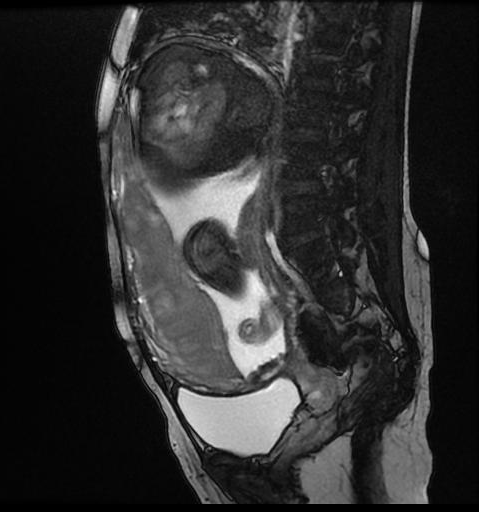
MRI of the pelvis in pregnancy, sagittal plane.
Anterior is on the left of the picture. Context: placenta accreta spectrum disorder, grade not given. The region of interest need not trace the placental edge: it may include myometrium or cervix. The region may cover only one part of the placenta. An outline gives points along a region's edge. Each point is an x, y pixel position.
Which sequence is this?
Balanced turbo field echo.
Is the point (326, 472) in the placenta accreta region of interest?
No, it is outside.
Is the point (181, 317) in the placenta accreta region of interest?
Yes, it is inside.
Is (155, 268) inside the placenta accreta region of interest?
Yes.
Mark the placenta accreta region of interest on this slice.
Placenta accreta region of interest: outline 126,113 141,185 227,339 234,370 245,381 282,374 273,383 224,396 190,388 161,369 140,325 119,245 113,178.